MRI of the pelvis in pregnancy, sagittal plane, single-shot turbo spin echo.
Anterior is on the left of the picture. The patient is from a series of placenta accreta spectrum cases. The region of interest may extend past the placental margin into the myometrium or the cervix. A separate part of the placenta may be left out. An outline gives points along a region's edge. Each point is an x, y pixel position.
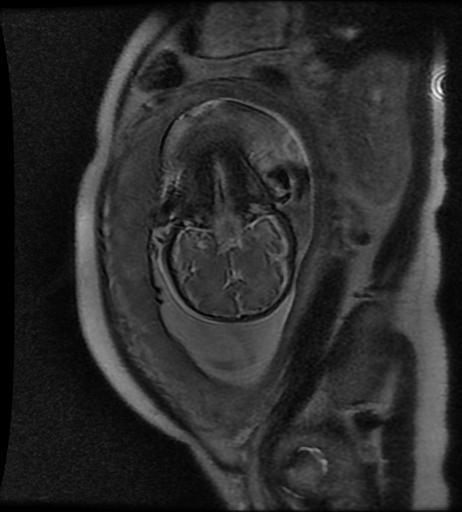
Placental region of interest: outline 161,131 156,162 162,188 149,232 154,311 167,341 196,373 227,390 264,396 245,437 200,427 157,389 121,338 107,271 105,199 116,164.
At its thickest the region measures about 15% of its long extent. It fills about 6% of the picture.